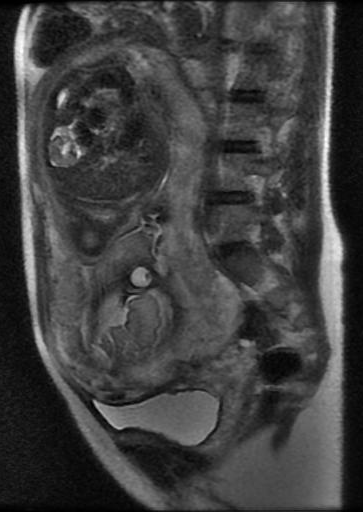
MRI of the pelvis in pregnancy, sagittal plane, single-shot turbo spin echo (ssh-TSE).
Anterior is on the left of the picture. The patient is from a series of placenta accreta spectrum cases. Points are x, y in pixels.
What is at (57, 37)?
Maternal bowel.
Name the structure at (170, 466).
Pubic bone.
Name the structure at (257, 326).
Rectum or sigmoid colon.
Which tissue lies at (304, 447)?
Subcutaneous fat.